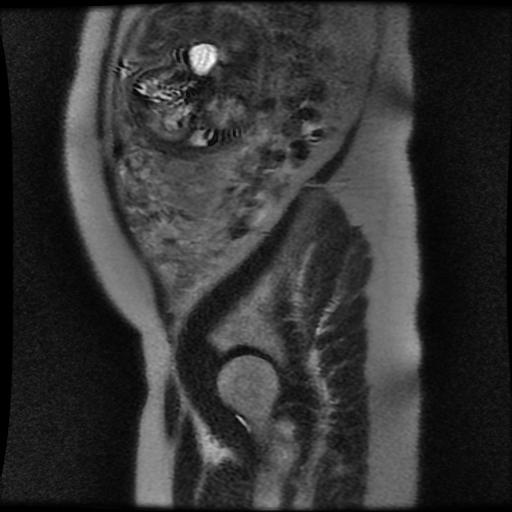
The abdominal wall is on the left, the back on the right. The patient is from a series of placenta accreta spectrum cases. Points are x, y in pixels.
Sagittal MRI of the gravid uterus, single-shot turbo spin echo (ssh-TSE).
Position of the fetal trunk: (241, 65).
Position of the subcutaneous fat: (383, 144).
Position of the placenta: (210, 190).
Position of the gluteal muscle: (329, 261) and (297, 400).
Position of the iliopsoas muscle: (252, 268).
Position of the hip bone: (248, 325).